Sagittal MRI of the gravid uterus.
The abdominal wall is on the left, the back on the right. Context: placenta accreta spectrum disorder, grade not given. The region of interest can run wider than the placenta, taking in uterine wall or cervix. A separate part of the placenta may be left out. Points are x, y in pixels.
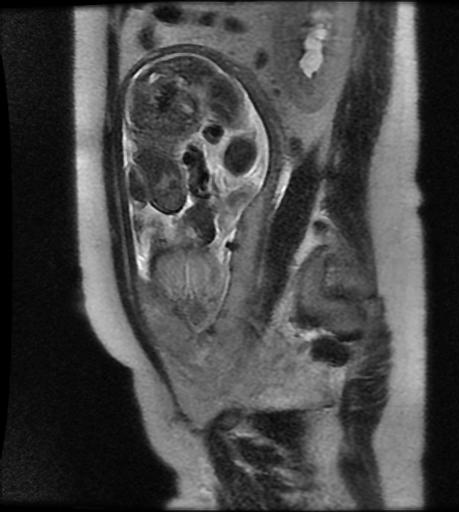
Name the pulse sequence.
Single-shot fast spin echo.
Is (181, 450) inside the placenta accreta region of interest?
No.
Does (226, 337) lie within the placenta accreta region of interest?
Yes, it lies within the region.